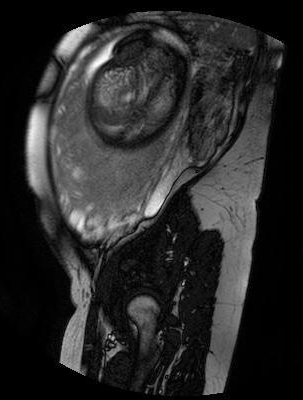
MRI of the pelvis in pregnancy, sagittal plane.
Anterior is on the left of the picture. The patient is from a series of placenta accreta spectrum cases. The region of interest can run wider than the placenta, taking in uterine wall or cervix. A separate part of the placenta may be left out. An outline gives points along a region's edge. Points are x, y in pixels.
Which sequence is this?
Balanced steady-state free precession.
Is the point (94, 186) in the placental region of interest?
Yes, it lies within the region.
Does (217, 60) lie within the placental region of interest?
No.
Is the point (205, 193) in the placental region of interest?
No, it is outside.
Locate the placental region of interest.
Placental region of interest: outline 72,68 81,72 84,126 90,140 107,153 136,151 158,141 185,107 167,165 146,200 141,221 118,240 89,242 70,225 53,195 49,124 62,77.